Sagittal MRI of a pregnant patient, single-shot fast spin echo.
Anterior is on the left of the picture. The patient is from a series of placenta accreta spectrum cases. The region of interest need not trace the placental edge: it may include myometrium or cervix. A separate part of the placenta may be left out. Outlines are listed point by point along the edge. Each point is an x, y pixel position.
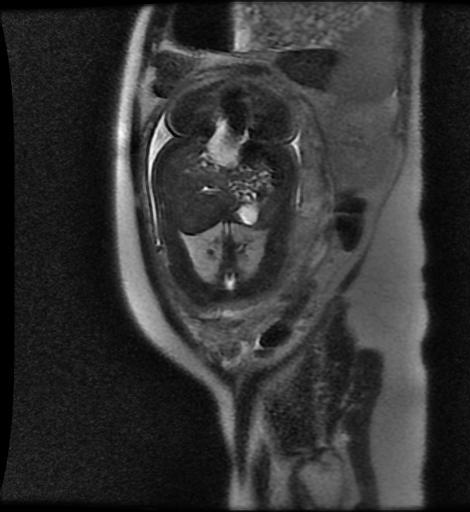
Position of the placental region of interest: outline 311,102 333,177 333,218 327,250 309,286 290,305 281,320 268,325 247,359 232,368 211,357 193,340 185,324 227,319 258,309 276,298 295,254 300,222 302,142 306,110.
The region fills about 4% of the picture. At its thickest the region measures about 15% of its long extent.